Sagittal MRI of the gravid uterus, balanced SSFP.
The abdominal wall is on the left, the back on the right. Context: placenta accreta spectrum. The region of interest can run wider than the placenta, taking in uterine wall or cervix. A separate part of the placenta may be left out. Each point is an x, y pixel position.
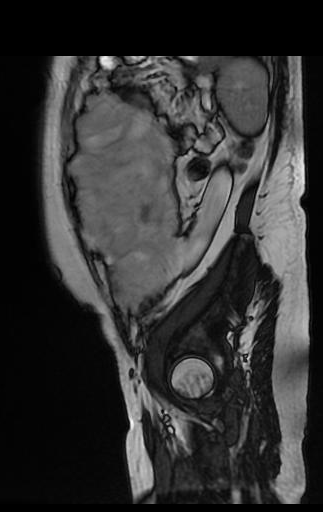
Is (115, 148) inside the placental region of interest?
Yes.
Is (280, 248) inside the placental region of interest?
No, it lies outside the region.
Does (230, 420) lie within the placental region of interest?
No, it is outside.